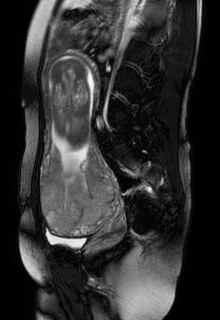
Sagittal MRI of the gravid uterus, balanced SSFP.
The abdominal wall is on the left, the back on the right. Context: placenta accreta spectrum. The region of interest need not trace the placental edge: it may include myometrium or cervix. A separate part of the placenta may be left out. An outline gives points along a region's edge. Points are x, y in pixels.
{"placenta accreta region of interest": "outline 92,142 96,143 118,186 124,207 123,229 116,237 109,239 54,234 44,218 41,203 42,163 53,143 60,157 62,175 68,180 77,174 83,175"}
From top to bottom the region covers roughly 30% of the picture.